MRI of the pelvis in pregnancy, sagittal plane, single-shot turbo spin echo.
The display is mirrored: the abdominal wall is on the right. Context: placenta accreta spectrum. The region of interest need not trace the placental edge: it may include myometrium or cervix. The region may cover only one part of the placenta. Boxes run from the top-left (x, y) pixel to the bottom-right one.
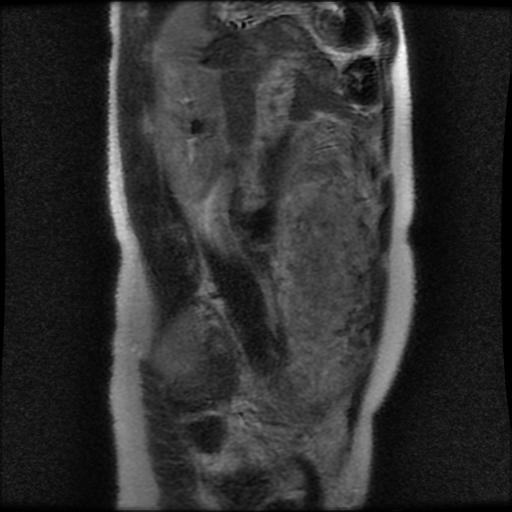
Placenta accreta region of interest: box (279, 134) to (377, 399).
The region is at most about 35% as thick as it is long.